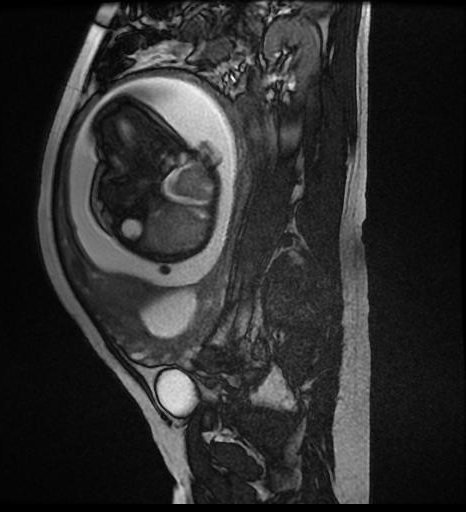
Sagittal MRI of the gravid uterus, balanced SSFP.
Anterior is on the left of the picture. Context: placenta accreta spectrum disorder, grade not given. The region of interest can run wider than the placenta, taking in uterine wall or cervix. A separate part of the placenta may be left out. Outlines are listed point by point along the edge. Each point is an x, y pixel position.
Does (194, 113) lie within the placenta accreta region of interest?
No.
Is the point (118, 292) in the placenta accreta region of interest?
Yes, it is inside.
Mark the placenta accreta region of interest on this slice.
Placenta accreta region of interest: outline 236,233 224,313 217,328 192,359 190,369 177,363 150,366 126,356 90,313 78,290 84,280 94,274 128,275 154,287 173,289 155,297 136,313 150,336 171,340 188,332 197,310 195,286 217,266 226,245.